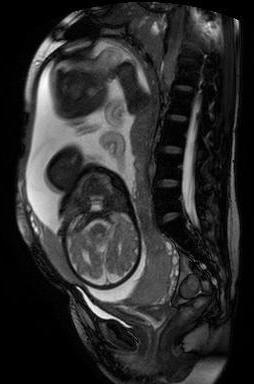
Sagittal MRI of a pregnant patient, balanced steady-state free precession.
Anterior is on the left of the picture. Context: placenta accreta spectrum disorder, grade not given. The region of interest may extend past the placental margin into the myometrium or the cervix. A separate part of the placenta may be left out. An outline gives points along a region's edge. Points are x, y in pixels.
Placental region of interest: outline (44, 228) (50, 231) (58, 239) (62, 255) (69, 270) (83, 284) (78, 285) (70, 283) (48, 259) (42, 245) (42, 233).
Measurements: The region fills about 1% of the picture.